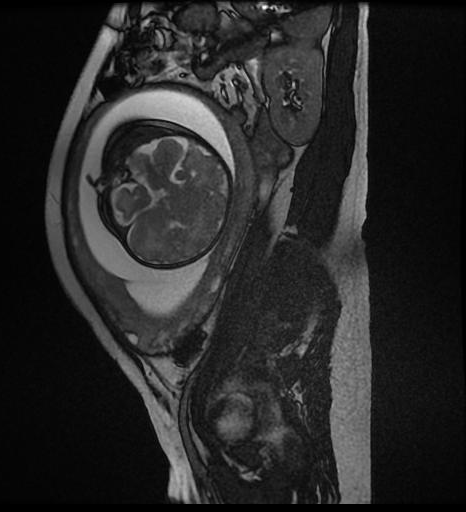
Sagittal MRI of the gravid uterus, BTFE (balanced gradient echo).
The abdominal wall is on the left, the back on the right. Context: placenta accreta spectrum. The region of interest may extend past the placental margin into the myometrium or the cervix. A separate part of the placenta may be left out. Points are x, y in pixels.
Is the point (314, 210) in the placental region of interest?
No.
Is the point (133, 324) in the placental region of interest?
Yes, it lies within the region.
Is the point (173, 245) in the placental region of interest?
No, it is outside.